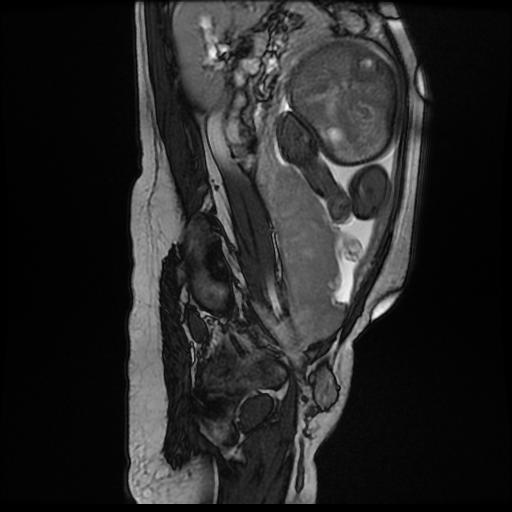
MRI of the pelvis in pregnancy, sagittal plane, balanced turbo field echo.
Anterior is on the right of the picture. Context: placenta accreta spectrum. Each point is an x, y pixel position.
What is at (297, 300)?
Placenta.
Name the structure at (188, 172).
Paraspinal muscle.
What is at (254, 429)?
Femoral head.
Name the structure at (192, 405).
Gluteal muscle.
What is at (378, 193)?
Fetal limb.